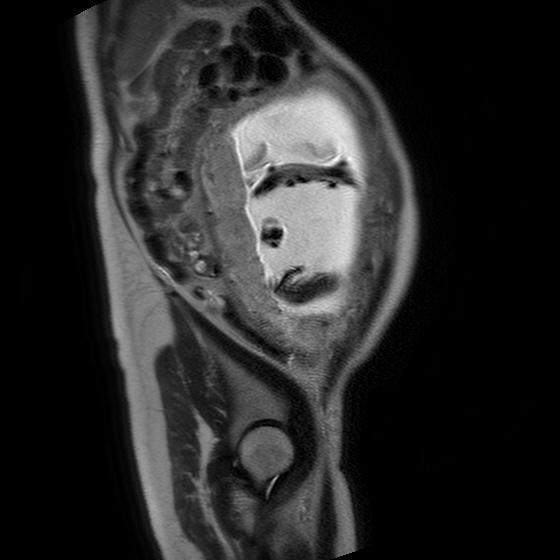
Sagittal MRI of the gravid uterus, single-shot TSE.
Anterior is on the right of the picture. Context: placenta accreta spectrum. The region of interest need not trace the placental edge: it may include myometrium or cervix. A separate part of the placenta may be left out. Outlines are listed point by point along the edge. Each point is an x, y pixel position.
Position of the placenta accreta region of interest: outline 217,126 198,160 214,251 253,327 275,345 300,356 323,354 344,334 351,309 333,321 319,316 296,320 278,309 266,287 252,225 245,215 246,183 237,166 233,139.
The region spans about 40% of the picture's height. It takes up about 3% of the picture's area.